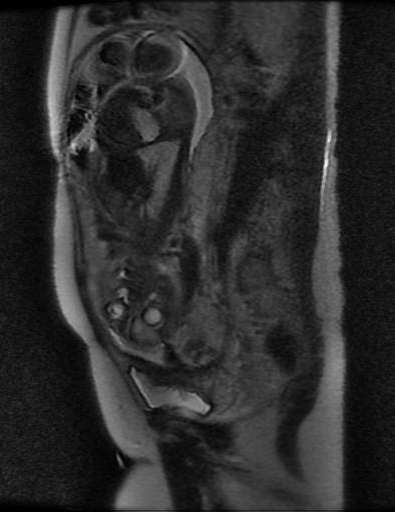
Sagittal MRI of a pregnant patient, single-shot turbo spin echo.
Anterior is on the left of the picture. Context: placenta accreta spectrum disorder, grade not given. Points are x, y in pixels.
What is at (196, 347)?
Myometrium.
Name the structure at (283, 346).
Rectum or sigmoid colon.
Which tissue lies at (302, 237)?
Paraspinal muscle.